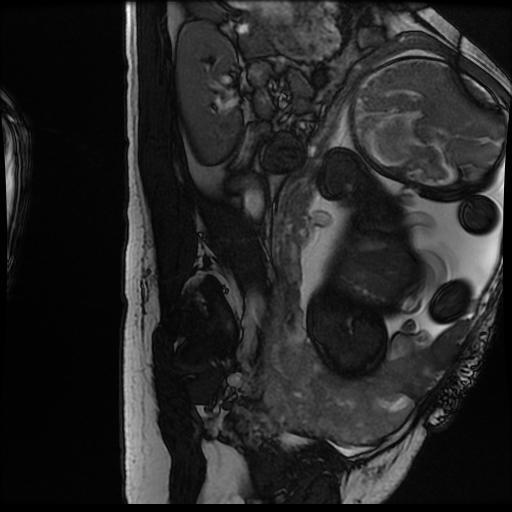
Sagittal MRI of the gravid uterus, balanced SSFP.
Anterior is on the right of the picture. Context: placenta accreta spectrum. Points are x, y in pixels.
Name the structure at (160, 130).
Paraspinal muscle.
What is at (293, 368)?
Placenta.
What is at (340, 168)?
Fetal limb.
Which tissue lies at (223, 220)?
Iliopsoas muscle.
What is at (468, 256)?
Amniotic fluid.